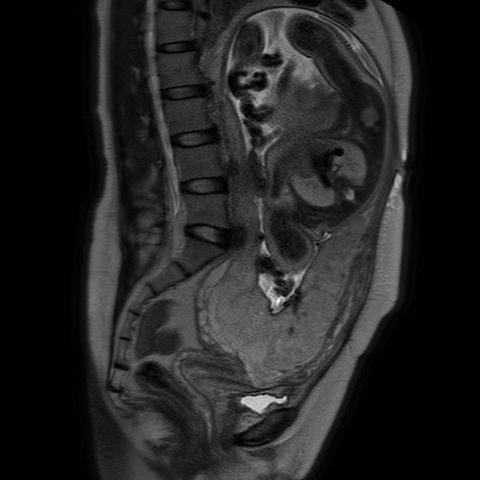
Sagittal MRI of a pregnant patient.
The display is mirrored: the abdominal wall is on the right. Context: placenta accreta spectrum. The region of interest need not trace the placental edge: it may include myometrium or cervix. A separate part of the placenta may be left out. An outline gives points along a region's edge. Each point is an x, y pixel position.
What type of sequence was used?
Single-shot turbo spin echo (ssh-TSE).
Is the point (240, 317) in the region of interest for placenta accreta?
Yes, it lies within the region.
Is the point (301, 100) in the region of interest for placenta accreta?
No.
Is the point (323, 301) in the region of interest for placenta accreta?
Yes.
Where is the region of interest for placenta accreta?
Region of interest for placenta accreta: outline 224,94 221,111 237,179 236,247 205,275 196,298 198,329 204,344 233,358 192,348 175,357 174,374 188,397 196,400 285,383 303,384 332,354 353,318 382,196 374,210 355,218 330,238 307,269 296,297 283,310 270,313 255,282 257,204 250,198 240,131.